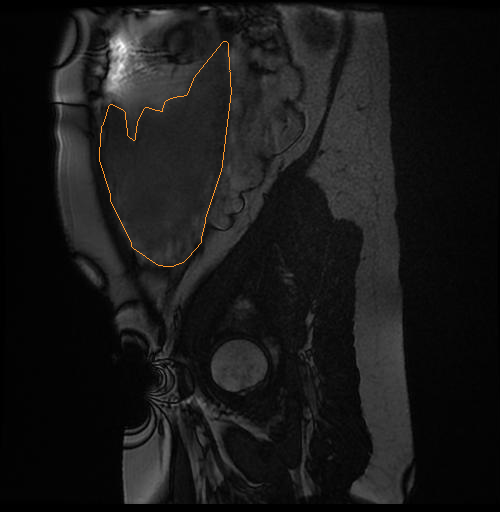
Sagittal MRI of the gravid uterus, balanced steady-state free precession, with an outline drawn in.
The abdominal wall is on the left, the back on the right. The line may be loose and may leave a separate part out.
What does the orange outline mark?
The region of interest for placenta accreta. It spans about 45% of the picture's height.